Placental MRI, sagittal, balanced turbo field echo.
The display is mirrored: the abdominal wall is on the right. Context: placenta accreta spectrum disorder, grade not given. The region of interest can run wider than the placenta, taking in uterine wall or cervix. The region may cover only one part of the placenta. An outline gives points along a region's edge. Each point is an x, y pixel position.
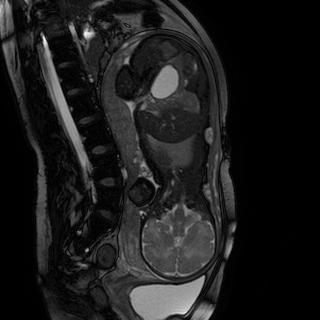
At its thickest the region of interest for placenta accreta measures about 10% of its long extent. It takes up about 5% of the picture's area.
{"region of interest for placenta accreta": "outline 136,36 130,36 116,49 107,63 101,84 100,99 103,111 111,125 127,168 124,204 119,230 118,259 116,266 103,276 104,288 112,299 124,297 126,286 129,284 157,279 147,269 141,258 137,243 138,215 126,195 128,185 135,177 137,170 137,154 131,119 125,104 112,89 119,65 128,53"}